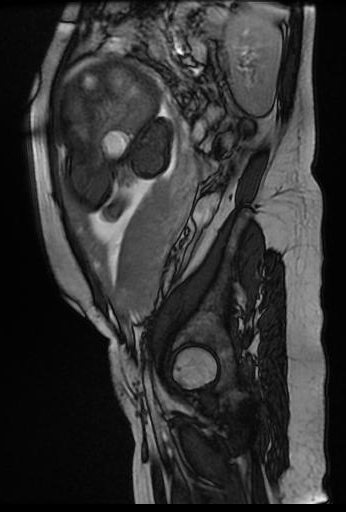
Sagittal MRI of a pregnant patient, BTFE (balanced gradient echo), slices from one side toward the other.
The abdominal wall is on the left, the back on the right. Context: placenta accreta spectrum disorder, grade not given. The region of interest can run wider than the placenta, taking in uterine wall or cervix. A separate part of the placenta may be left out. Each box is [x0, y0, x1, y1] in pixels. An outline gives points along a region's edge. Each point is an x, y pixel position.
Image 1: placental region of interest, outline 59,173 88,218 91,233 104,253 106,278 112,287 117,278 127,229 138,207 163,180 189,179 193,190 190,209 167,255 149,317 135,322 118,309 103,290 68,219 59,190.
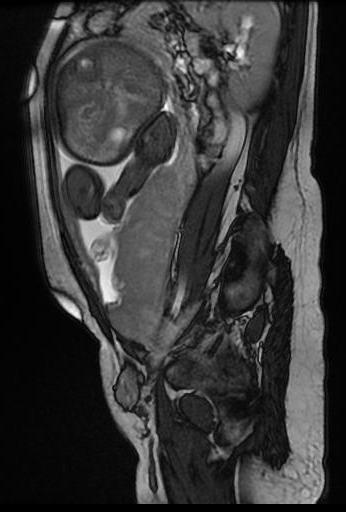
Image 2: region of interest, outline 186,141 197,178 177,226 161,317 150,340 135,342 118,334 106,316 107,306 121,299 121,227 157,171 180,161.
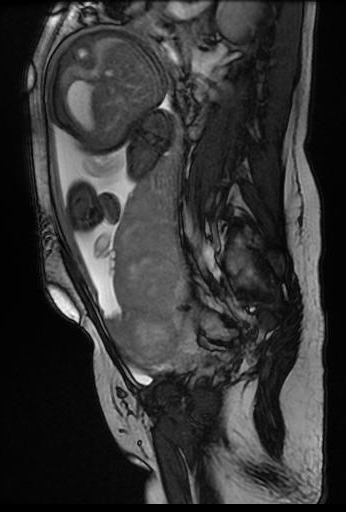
Image 3: region of interest, box [106, 154, 194, 370].
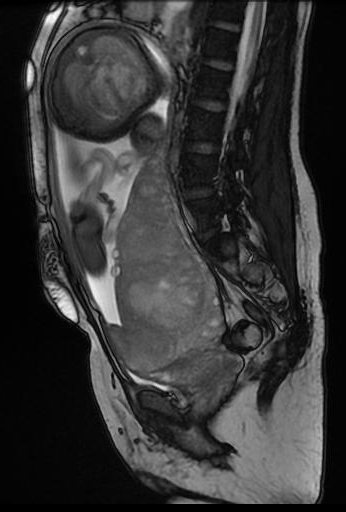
Image 4: region of interest, outline 149,155 168,167 183,222 216,281 223,323 217,337 243,362 234,383 178,386 148,378 129,370 106,340 103,323 122,327 115,281 119,222.
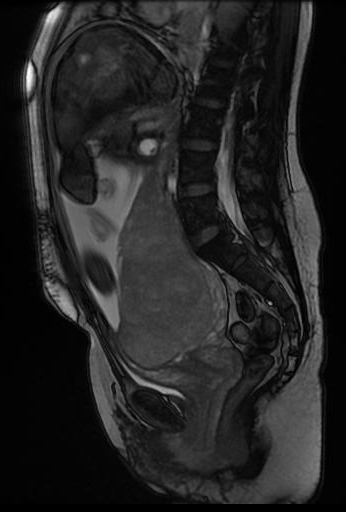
Image 5: region of interest, box [115, 155, 240, 392].
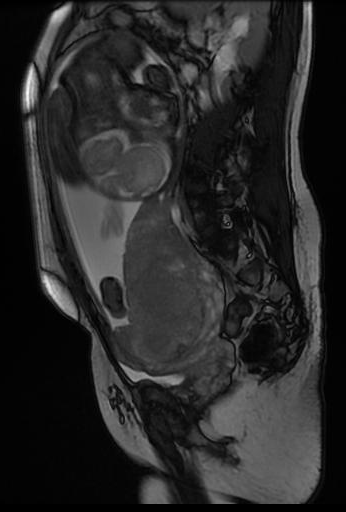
Image 6: region of interest, box [108, 186, 224, 374].
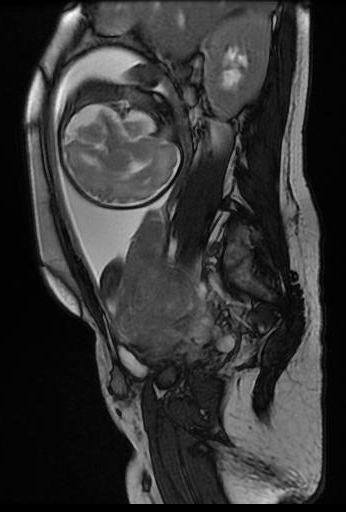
Image 7: region of interest, box [112, 210, 212, 368].
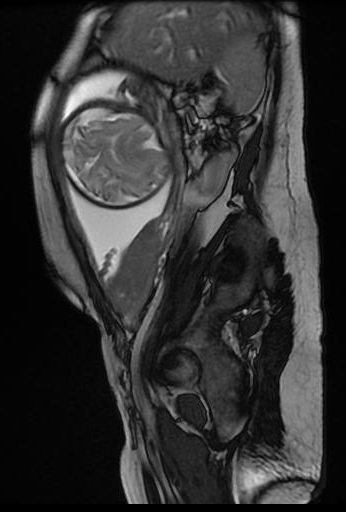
Image 8: region of interest, outline 174,209 176,231 135,330 116,313 105,290 117,276 137,234.